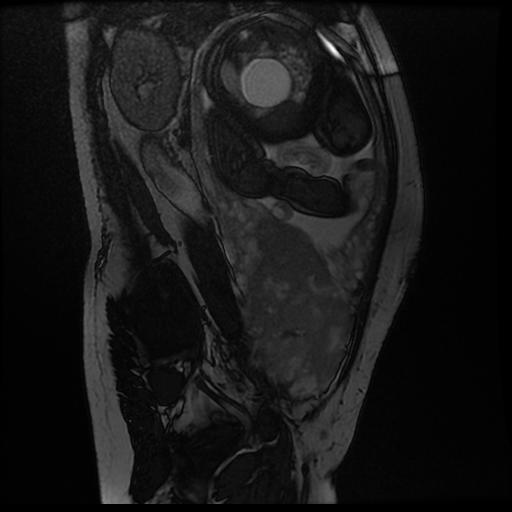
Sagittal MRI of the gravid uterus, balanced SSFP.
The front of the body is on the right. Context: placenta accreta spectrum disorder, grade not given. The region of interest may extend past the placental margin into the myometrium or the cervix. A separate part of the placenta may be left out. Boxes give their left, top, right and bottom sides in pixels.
Measurements: From top to bottom the placental region of interest covers roughly 40% of the picture.
Placental region of interest: box left=217, top=204, right=356, bottom=401.